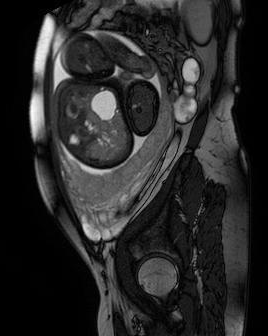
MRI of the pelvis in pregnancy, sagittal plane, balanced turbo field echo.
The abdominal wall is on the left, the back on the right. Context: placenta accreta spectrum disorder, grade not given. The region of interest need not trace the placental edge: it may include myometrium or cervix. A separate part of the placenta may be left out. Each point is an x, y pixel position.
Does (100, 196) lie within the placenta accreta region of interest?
Yes, it lies within the region.
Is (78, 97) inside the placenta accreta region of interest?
No.
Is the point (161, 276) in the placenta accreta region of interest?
No, it is outside.